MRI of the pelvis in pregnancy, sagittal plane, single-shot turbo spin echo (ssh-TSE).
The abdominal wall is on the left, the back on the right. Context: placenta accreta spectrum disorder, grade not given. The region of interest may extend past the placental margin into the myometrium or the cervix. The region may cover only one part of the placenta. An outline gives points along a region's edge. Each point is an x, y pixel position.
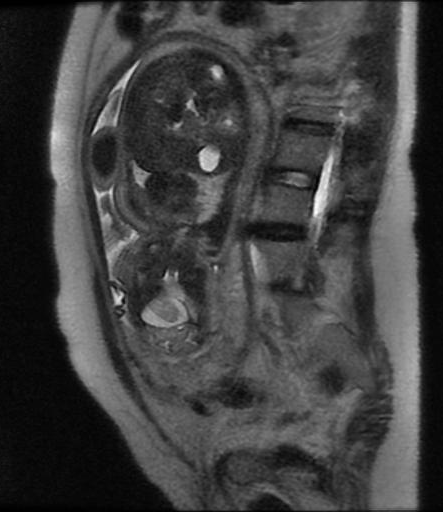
Placenta accreta region of interest: outline 256,78 266,96 272,126 257,165 243,235 249,309 244,353 229,383 205,398 170,396 138,370 119,322 149,359 167,366 190,363 211,352 219,336 221,270 241,212 258,121.
- The region spans about 65% of the picture's height.
- It fills about 3% of the picture.